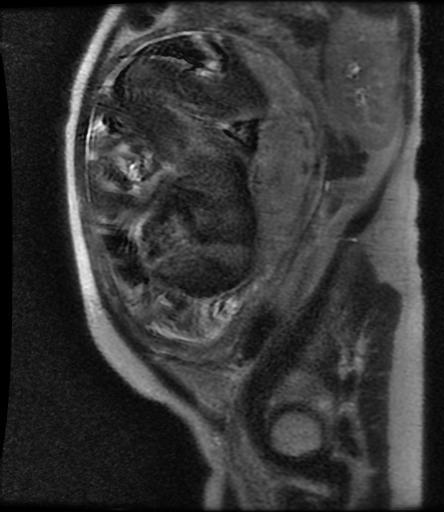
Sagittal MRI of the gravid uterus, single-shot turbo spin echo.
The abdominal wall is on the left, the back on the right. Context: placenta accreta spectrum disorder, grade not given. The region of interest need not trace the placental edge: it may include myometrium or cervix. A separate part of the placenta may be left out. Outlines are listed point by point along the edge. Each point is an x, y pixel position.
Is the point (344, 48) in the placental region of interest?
No, it is outside.
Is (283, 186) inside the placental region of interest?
Yes.
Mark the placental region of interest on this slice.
Placental region of interest: outline 231,33 271,46 294,71 311,100 322,139 323,186 273,298 251,319 224,364 203,364 197,363 227,330 259,272 255,189 271,102 268,90 249,69.